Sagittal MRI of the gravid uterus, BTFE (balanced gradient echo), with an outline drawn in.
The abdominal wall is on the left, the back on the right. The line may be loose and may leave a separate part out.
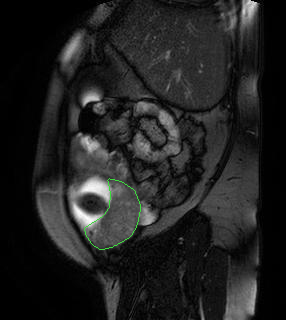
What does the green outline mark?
The placental region of interest. From top to bottom the region covers roughly 20% of the picture. It takes up about 2% of the picture's area.